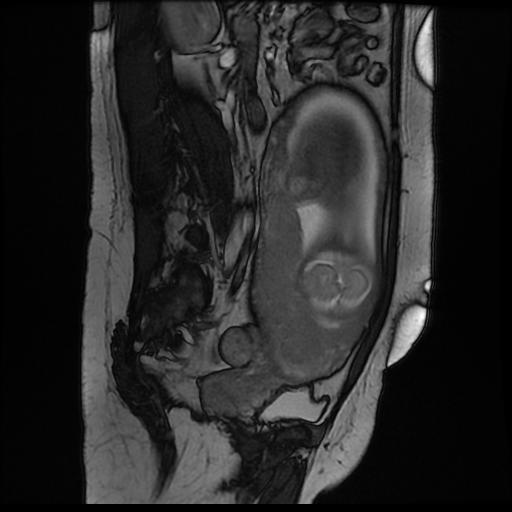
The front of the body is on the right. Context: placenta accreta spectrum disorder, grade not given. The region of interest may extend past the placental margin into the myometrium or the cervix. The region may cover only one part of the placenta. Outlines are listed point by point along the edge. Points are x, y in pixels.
Sagittal MRI of a pregnant patient, balanced steady-state free precession.
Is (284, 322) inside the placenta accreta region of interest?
Yes, it lies within the region.
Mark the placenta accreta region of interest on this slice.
Placenta accreta region of interest: outline (278, 186) (263, 207) (250, 277) (251, 311) (261, 343) (277, 371) (287, 381) (312, 381) (345, 362) (374, 318) (379, 292) (378, 287) (365, 313) (348, 325) (327, 328) (313, 322) (292, 293) (300, 236) (297, 215).